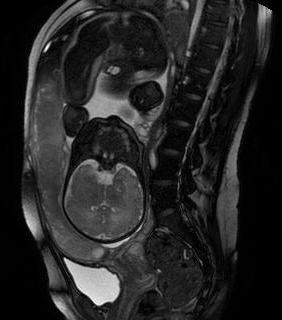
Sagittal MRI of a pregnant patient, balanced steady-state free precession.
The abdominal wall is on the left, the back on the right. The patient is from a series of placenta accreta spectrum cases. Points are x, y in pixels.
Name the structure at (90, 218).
Fetal brain.
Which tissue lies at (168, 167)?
Maternal vertebral body.
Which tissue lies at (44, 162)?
Placenta.
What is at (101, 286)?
Maternal bladder.